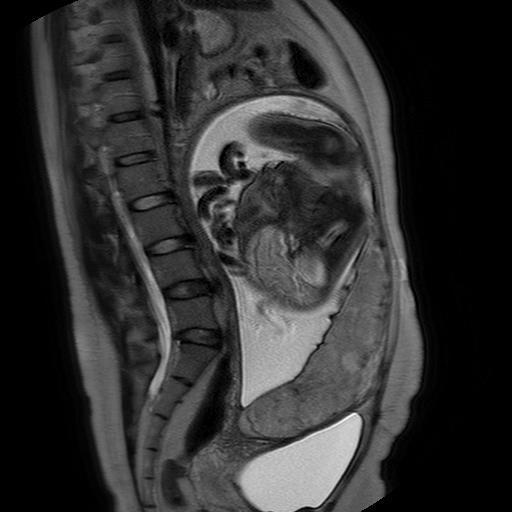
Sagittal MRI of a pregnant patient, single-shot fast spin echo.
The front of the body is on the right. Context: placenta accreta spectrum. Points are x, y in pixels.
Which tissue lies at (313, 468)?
Maternal bladder.
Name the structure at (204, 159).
Amniotic fluid.
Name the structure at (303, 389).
Placenta.
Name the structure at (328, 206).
Fetal trunk.